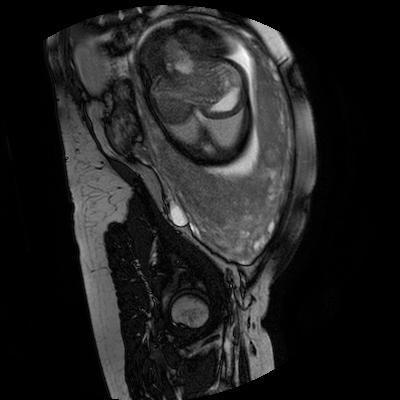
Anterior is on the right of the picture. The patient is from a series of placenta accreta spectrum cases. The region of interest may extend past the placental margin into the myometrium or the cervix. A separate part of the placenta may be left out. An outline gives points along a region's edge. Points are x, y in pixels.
Sagittal MRI of a pregnant patient, balanced SSFP.
The region of interest for placenta accreta spans about 55% of the picture's height. It fills about 8% of the picture.
Position of the region of interest for placenta accreta: outline (259, 45) (258, 120) (262, 154) (255, 174) (223, 181) (175, 155) (160, 133) (147, 128) (158, 164) (183, 208) (191, 231) (204, 246) (220, 256) (248, 265) (273, 237) (285, 205) (295, 158) (287, 93) (269, 55).